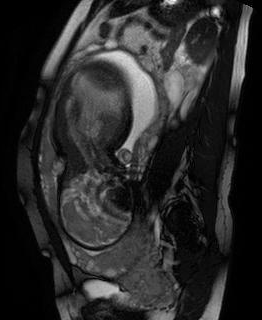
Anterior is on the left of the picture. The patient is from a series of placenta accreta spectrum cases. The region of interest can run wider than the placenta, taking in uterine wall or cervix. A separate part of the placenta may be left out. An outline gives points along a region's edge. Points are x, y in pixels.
Sagittal MRI of a pregnant patient, BTFE (balanced gradient echo).
{"region of interest for placenta accreta": "outline 43,138 54,157 50,171 54,183 56,211 68,241 89,256 98,256 109,252 123,240 137,216 144,221 149,241 140,263 119,278 88,274 69,260 61,237 48,214 39,184 38,150"}
The region spans about 45% of the picture's height.